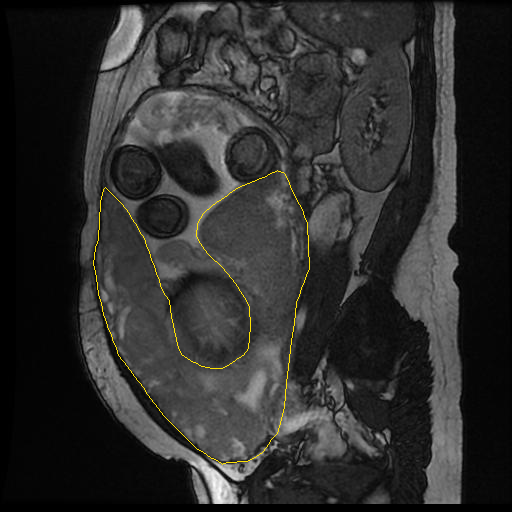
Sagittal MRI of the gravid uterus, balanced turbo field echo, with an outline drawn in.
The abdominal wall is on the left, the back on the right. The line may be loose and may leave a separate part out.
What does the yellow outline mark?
The placenta accreta region of interest. It takes up about 12% of the picture's area. It spans about 55% of the picture's height.